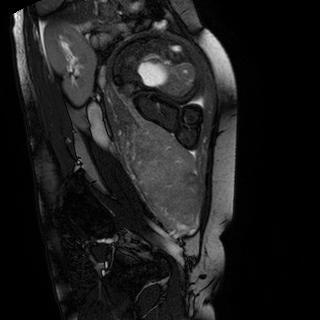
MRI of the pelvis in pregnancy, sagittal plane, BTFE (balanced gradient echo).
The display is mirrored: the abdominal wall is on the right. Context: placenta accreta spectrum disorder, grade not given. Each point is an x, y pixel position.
Fetal trunk: (137, 50) and (183, 72).
Maternal kidney: (54, 54).
Fetal limb: (187, 135).
Placenta: (170, 178).
Iliopsoas muscle: (118, 191).
Hip or thigh muscle: (159, 297).